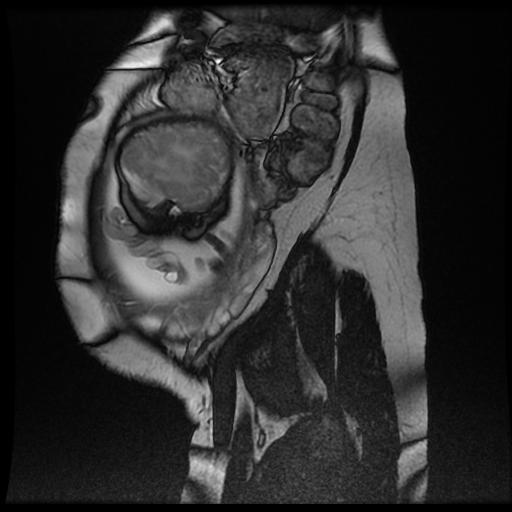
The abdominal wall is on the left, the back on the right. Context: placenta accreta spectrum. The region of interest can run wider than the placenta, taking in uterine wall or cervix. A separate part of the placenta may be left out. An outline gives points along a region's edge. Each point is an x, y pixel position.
Sagittal MRI of the gravid uterus, balanced SSFP.
The placenta accreta region of interest spans about 35% of the picture's height. It fills about 3% of the picture.
Position of the placenta accreta region of interest: outline 248,165 260,177 257,213 271,225 274,246 250,297 205,341 182,355 154,340 125,312 119,280 128,298 136,302 184,299 213,282 233,256 241,234.